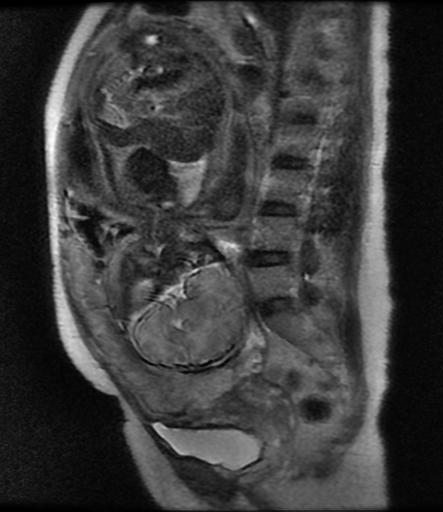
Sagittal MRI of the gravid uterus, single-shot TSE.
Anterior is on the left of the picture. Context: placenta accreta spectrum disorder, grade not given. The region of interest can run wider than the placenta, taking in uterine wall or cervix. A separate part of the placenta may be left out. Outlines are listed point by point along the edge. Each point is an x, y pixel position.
- The placental region of interest takes up about 6% of the picture's area.
Placental region of interest: outline 66,233 88,257 92,280 124,346 145,367 192,377 216,374 247,345 254,317 265,343 261,375 282,389 293,409 293,422 284,439 272,442 234,426 174,424 142,414 81,335 62,270 60,239.